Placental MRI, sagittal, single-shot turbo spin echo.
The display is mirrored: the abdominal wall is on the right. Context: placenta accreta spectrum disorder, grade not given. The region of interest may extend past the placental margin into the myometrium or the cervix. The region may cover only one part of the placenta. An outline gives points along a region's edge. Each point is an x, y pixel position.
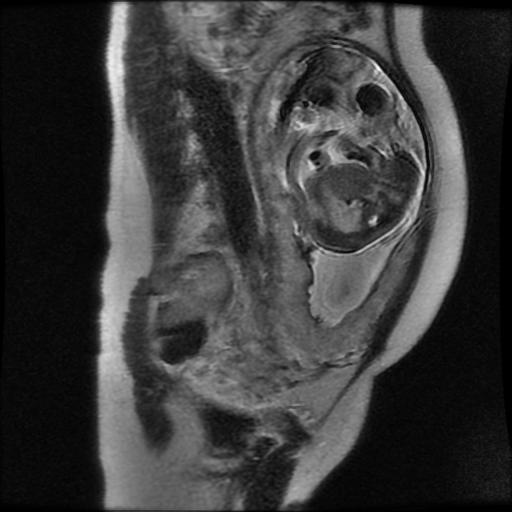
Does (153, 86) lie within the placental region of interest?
No, it is outside.
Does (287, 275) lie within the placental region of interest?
Yes, it is inside.
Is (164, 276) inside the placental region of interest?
No.
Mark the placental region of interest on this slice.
Placental region of interest: outline 271,71 249,114 249,157 261,188 265,304 272,334 276,343 292,357 346,363 358,354 366,341 413,251 417,225 408,234 395,262 365,306 335,324 323,326 312,312 307,292 310,268 298,246 272,168 267,132.